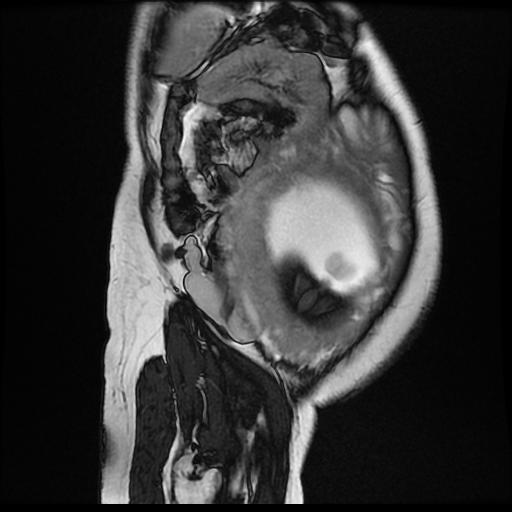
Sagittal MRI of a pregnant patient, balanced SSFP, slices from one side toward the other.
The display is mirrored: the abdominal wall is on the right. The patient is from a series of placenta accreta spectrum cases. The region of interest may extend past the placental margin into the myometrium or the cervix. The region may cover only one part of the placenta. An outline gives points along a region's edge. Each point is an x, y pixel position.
Image 1: region of interest for placenta accreta, outline 298,157 262,171 230,196 218,220 217,250 241,312 269,355 323,365 355,342 377,301 321,330 302,328 282,307 261,233 268,201 323,168 318,158.
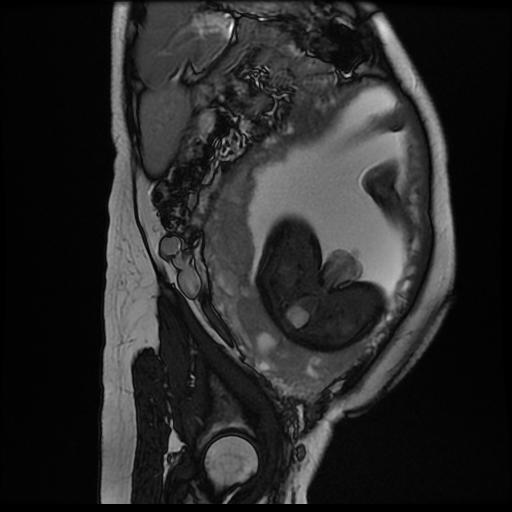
Image 2: region of interest, outline 349,83 330,87 312,99 227,171 212,199 205,226 207,290 238,343 241,358 271,383 302,398 318,397 383,333 336,352 312,352 282,336 265,319 248,281 250,232 242,208 250,194 250,170 282,162 294,141 319,138 328,119 358,87.
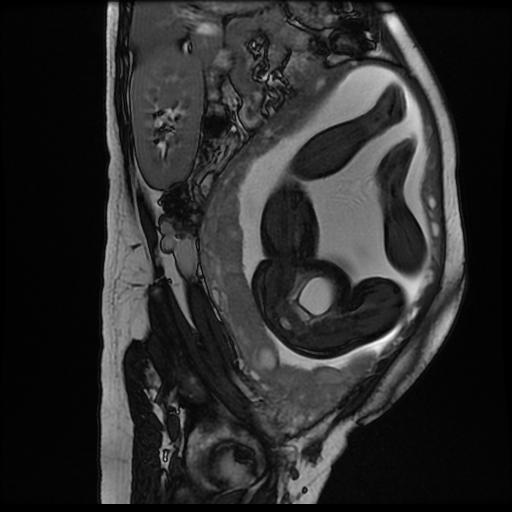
Image 3: region of interest, outline 348,71 312,79 235,150 213,188 201,228 198,256 234,356 265,420 285,439 304,434 337,407 373,355 336,371 287,368 277,362 243,283 238,190 246,168 274,139 307,119.
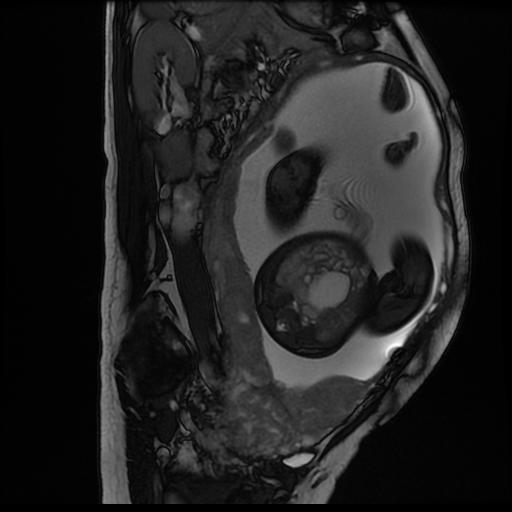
Image 4: region of interest, outline 238,156 218,174 209,191 203,210 203,246 223,333 225,370 215,421 230,457 250,462 306,452 361,403 376,375 370,380 334,378 309,391 282,385 271,377 258,348 247,273 229,222.
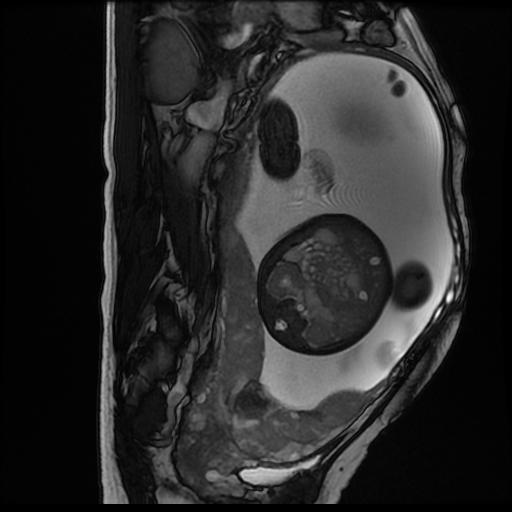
Image 5: region of interest, outline 247,135 232,154 222,194 223,290 210,351 196,366 180,413 174,448 180,474 298,464 362,412 387,378 376,389 338,392 300,410 281,409 264,394 252,259 232,216 243,195.
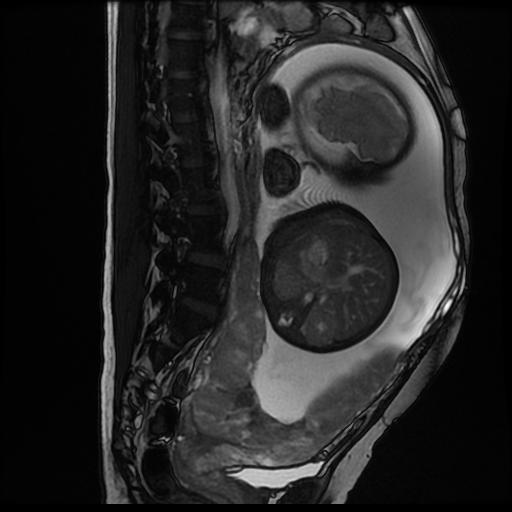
Image 6: region of interest, outline 238,236 224,312 200,350 182,405 175,457 189,472 222,466 302,467 400,375 393,347 343,380 290,426 258,412 249,377 267,335 267,318 256,290 254,246.
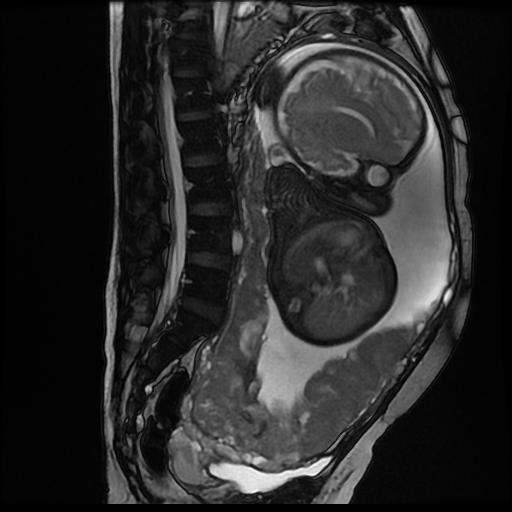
Image 7: region of interest, outline 247,122 237,188 242,246 229,312 225,328 203,338 193,389 169,442 178,480 198,486 222,479 211,460 261,473 312,464 386,380 395,379 416,334 389,328 367,336 345,362 313,374 293,410 279,400 269,412 261,405 253,363 265,314 268,234 263,164.
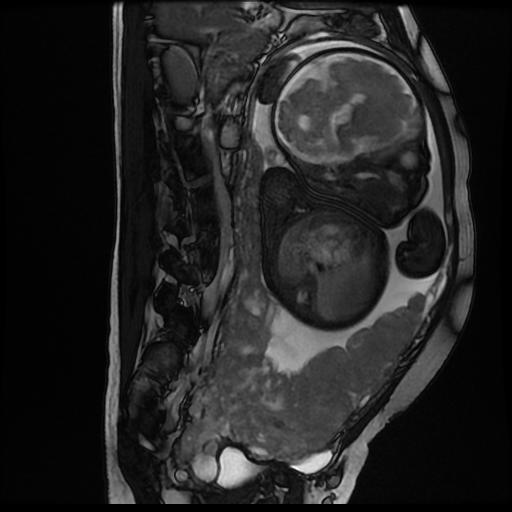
Image 8: region of interest, outline 248,131 233,167 236,270 211,371 186,397 176,462 216,455 230,445 258,463 298,465 327,446 382,388 431,309 431,288 361,330 349,352 334,350 292,377 269,372 261,358 275,310 258,268 260,149.
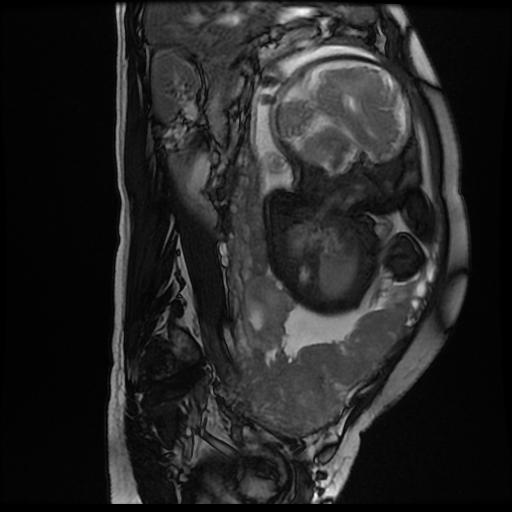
Image 9: region of interest, outline 243,138 231,197 226,278 230,350 239,393 247,411 269,430 284,438 313,437 335,424 360,383 387,357 419,309 415,301 396,311 367,316 343,340 316,345 292,362 287,360 282,355 281,339 284,297 267,274 267,240 255,167.
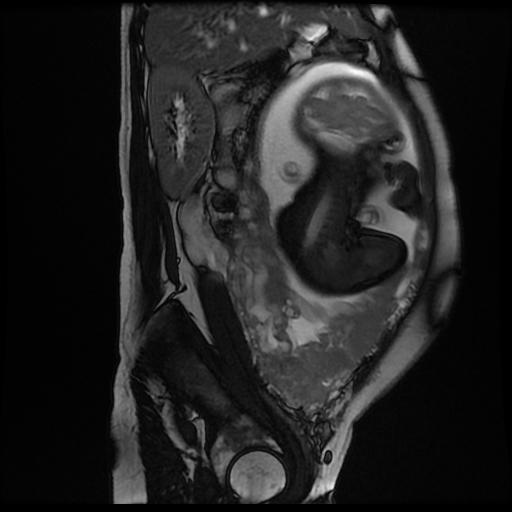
Image 10: region of interest, outline 244,166 230,225 227,282 253,349 256,371 285,404 294,408 300,403 313,413 331,401 391,330 412,283 414,264 410,261 376,296 323,330 317,343 289,351 282,322 283,274 274,234 263,192.
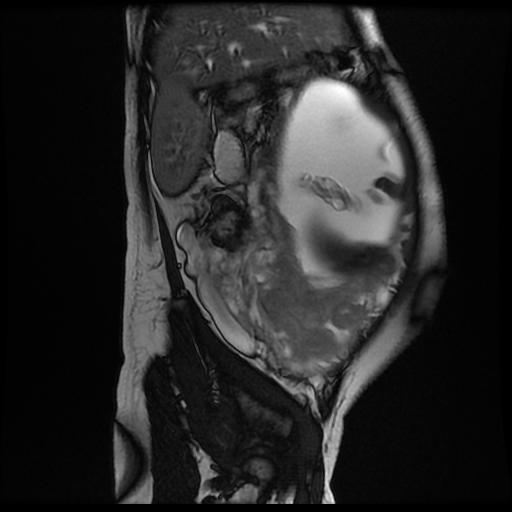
Image 11: region of interest, outline 253,151 246,182 253,242 220,265 225,306 247,336 261,346 276,372 312,384 326,383 402,281 403,234 392,244 395,267 391,271 380,278 353,280 336,292 315,293 300,270 290,235.